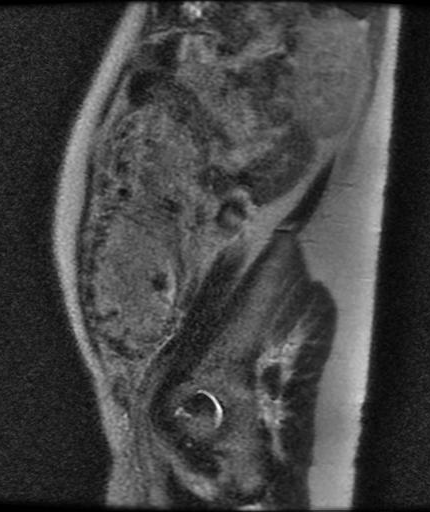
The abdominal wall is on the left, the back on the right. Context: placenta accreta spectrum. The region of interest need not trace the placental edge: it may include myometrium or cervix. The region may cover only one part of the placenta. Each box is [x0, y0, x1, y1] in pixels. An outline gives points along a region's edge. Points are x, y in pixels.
Sagittal MRI of a pregnant patient, single-shot turbo spin echo, slices from one side toward the other.
Image 1: placental region of interest, box [83, 104, 212, 358].
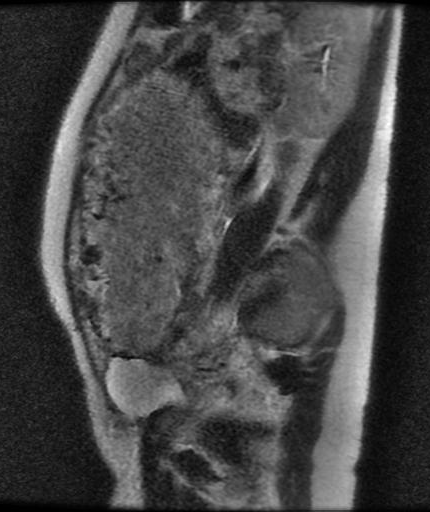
Image 2: region of interest, box [74, 69, 219, 363].
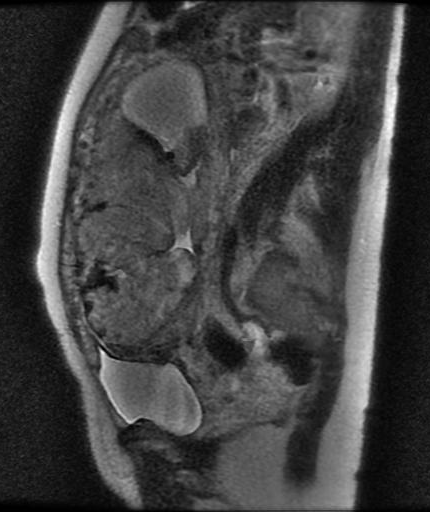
Image 3: region of interest, box [65, 102, 199, 362].
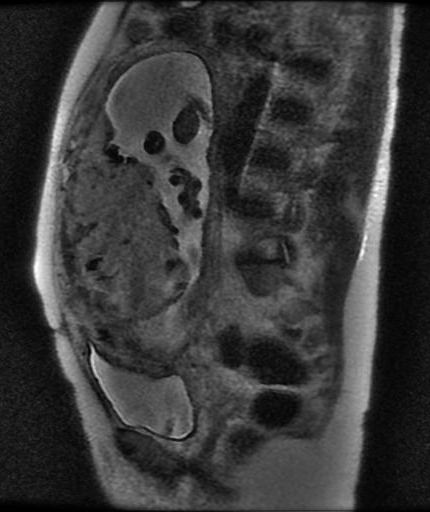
Image 4: region of interest, box [59, 111, 187, 354].
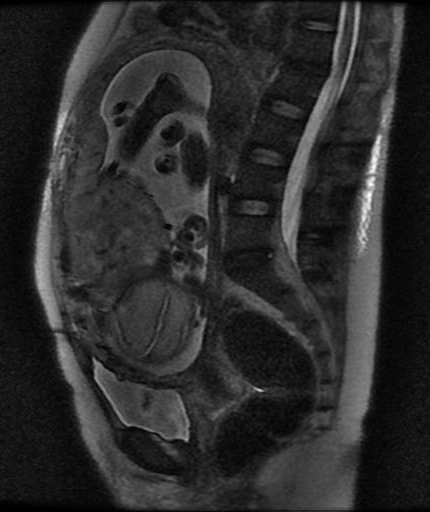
Image 5: region of interest, outline 65,172 131,177 155,201 166,231 166,257 159,268 121,288 108,307 105,324 96,330 111,353 142,371 174,376 194,369 205,354 220,347 243,389 230,407 212,410 196,404 183,388 149,385 122,376 104,365 73,331 68,307 57,288 55,262 53,207 57,182.
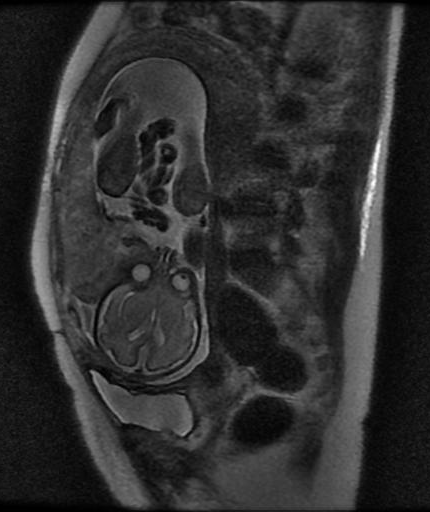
Image 6: region of interest, outline 91,179 112,224 129,243 151,251 151,261 134,261 115,287 95,298 78,295 61,278 52,217 58,186.
The region is largest on image 2.